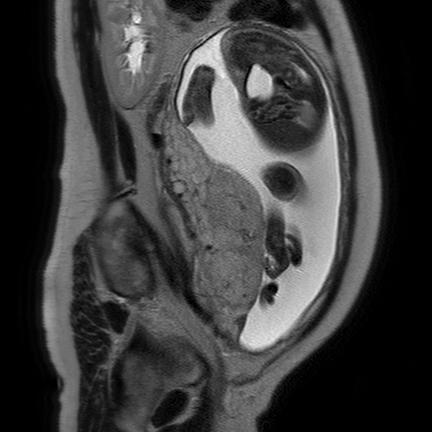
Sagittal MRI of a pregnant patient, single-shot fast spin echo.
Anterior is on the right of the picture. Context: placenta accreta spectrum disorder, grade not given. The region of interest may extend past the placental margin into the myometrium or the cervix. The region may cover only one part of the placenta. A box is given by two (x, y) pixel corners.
The placenta accreta region of interest takes up about 6% of the picture's area. It spans about 45% of the picture's height.
{"placenta accreta region of interest": "box (166, 162)-(263, 346)"}